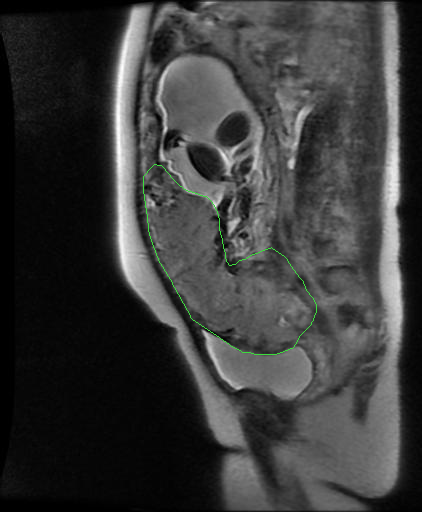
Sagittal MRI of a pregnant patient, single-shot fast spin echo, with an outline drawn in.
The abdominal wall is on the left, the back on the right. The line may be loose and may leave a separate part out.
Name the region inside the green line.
The region of interest for placenta accreta. It is at most about 40% as thick as it is long. It takes up about 7% of the picture's area.